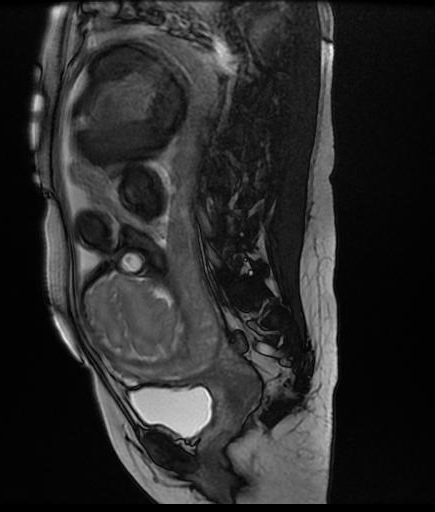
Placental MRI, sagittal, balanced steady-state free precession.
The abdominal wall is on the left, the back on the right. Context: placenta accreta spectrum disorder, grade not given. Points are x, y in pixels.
Myometrium: (209, 63).
Amniotic fluid: (96, 180).
Paraspinal muscle: (285, 228).
Fetal brain: (96, 329).
Subcutaneous fat: (289, 468).